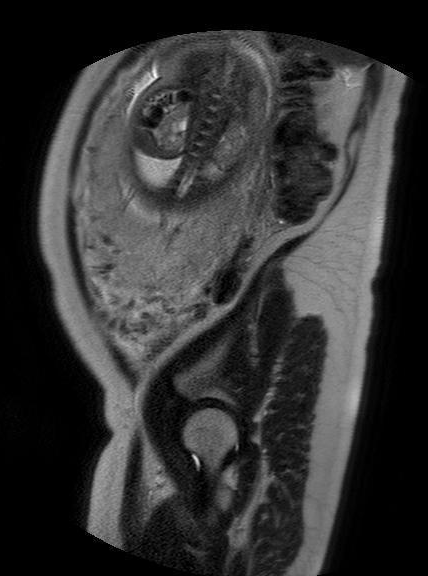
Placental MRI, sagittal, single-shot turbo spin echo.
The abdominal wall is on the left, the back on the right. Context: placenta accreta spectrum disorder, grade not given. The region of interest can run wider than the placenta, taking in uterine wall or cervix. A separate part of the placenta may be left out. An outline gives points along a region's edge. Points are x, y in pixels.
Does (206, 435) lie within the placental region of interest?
No.
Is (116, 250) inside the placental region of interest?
Yes, it lies within the region.
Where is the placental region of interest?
Placental region of interest: outline (123, 74) (132, 77) (119, 107) (117, 176) (133, 215) (155, 226) (193, 217) (264, 159) (247, 212) (189, 318) (154, 340) (103, 322) (75, 247) (72, 177) (84, 130) (102, 91).